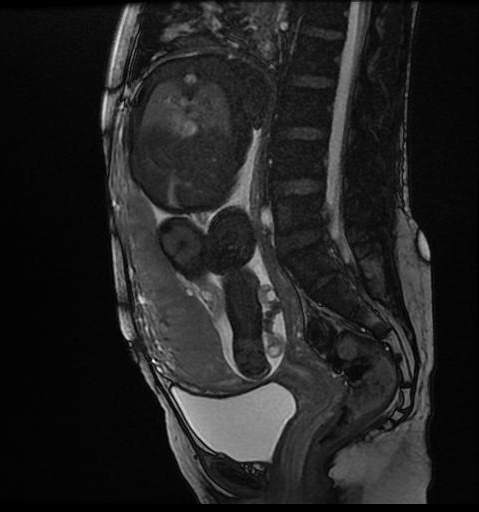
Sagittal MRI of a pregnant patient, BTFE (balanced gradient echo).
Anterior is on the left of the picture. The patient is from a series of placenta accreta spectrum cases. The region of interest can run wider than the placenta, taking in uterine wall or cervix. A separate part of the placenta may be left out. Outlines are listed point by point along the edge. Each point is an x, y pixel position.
The placenta accreta region of interest is at most about 20% as thick as it is long. It fills about 6% of the picture.
{"placenta accreta region of interest": "outline (118, 140) (131, 187) (151, 211) (172, 270) (210, 315) (238, 376) (255, 384) (270, 381) (283, 366) (291, 339) (337, 373) (347, 387) (340, 397) (321, 411) (303, 415) (290, 391) (273, 382) (225, 398) (208, 398) (192, 394) (162, 375) (141, 339) (127, 258) (114, 221) (110, 169)"}